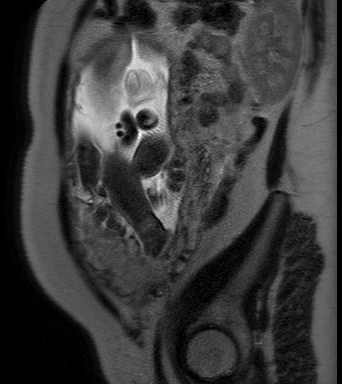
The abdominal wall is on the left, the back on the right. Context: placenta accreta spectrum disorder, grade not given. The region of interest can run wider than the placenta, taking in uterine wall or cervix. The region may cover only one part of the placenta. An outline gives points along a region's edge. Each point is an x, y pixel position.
Sagittal MRI of the gravid uterus, single-shot TSE.
The region of interest for placenta accreta fills about 5% of the picture.
{"region of interest for placenta accreta": "outline 199,160 208,181 196,241 186,262 154,297 136,299 117,291 85,257 72,225 73,198 88,203 107,227 131,236 142,255 158,256 173,245"}